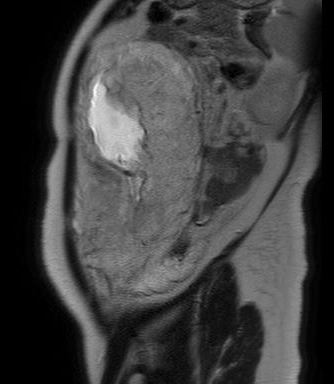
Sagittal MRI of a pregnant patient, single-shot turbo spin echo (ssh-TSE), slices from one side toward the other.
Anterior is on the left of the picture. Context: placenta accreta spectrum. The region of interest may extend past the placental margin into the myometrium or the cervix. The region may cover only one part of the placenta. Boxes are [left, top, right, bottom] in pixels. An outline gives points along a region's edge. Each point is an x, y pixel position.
Image 1: region of interest for placenta accreta, box [72, 41, 203, 283].
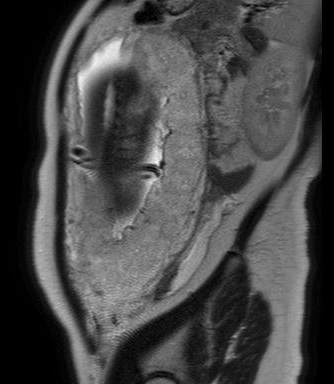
Image 2: region of interest, outline 136,27 176,33 194,48 206,89 207,182 192,237 148,297 132,313 101,317 80,302 66,274 66,169 67,162 96,187 111,234 120,241 163,171 165,144 172,131 164,110 169,94 147,83 133,61.
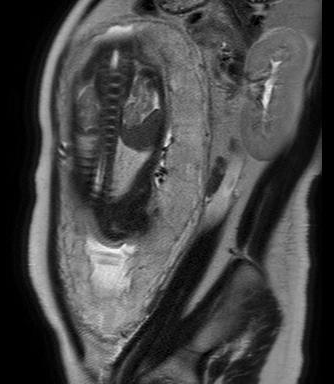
Image 3: region of interest, outline 147,19 173,24 191,38 206,71 207,173 201,215 148,310 125,335 102,340 71,309 58,265 59,214 64,185 81,222 83,252 91,260 88,280 95,294 106,300 129,294 136,248 159,213 158,185 172,139 169,58 144,28.
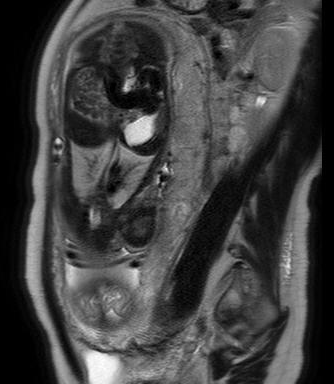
Image 4: region of interest, outline 133,7 172,12 204,42 207,57 206,184 196,219 158,295 150,327 144,319 138,278 163,223 173,126 173,41 148,17 120,14.
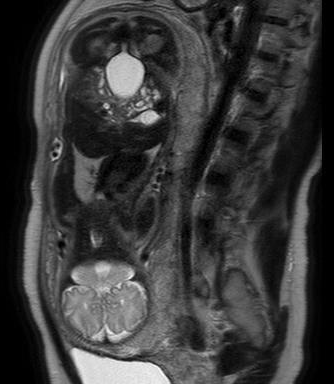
Image 5: region of interest, outline 161,7 191,21 204,47 208,72 205,116 178,196 176,325 160,353 112,359 112,350 136,340 150,319 150,260 159,240 163,220 161,191 179,125 179,96 185,75 187,46 178,30 162,15.
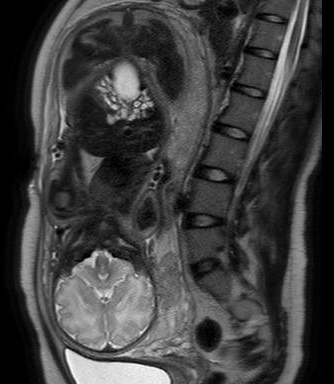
Image 6: region of interest, outline 172,12 189,19 202,40 211,99 204,136 174,201 177,254 192,301 191,341 207,363 196,382 167,366 127,360 151,334 160,315 154,265 166,219 166,187 172,178 168,142 191,68 168,16.
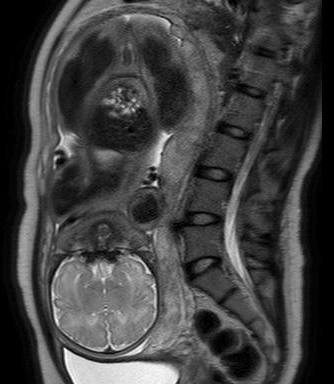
Image 7: region of interest, outline 176,20 188,26 200,44 211,72 215,94 211,121 171,226 181,276 190,290 194,307 188,330 179,335 167,349 140,354 157,330 162,312 158,231 165,218 167,205 167,198 161,184 163,156 168,141 191,119 196,110 194,89 187,69 183,41 170,30.
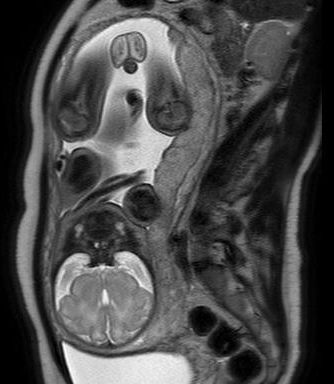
Image 8: region of interest, outline 180,42 195,44 212,67 219,86 218,114 215,138 206,163 168,236 168,252 186,283 186,325 170,342 157,349 145,350 140,342 158,313 157,274 149,235 161,214 161,198 155,187 156,173 163,154 178,136 191,129 194,117 179,67 177,49.
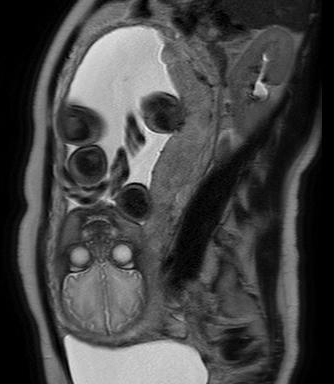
Image 9: region of interest, outline 175,39 195,51 216,82 214,145 171,239 164,262 165,303 158,322 131,342 148,309 144,231 154,203 151,183 155,167 184,121 183,99 163,62 163,46.
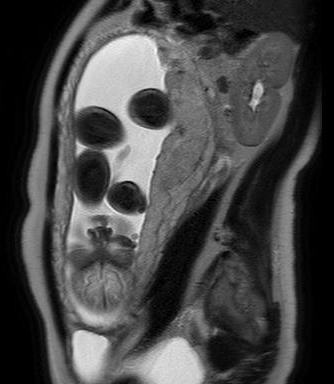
Image 10: region of interest, outline 162,36 176,41 196,62 213,94 218,132 210,164 127,323 142,223 152,203 150,183 163,144 178,125 167,67 159,53.
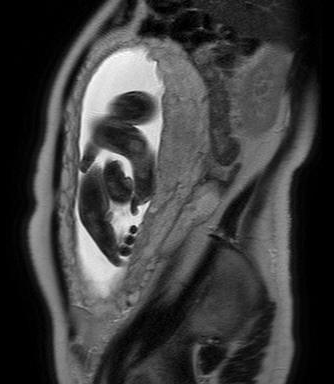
Image 11: region of interest, outline 168,39 189,57 201,76 209,111 210,147 152,262 135,289 127,290 122,289 127,266 154,199 160,174 163,97 167,83 149,48 150,42.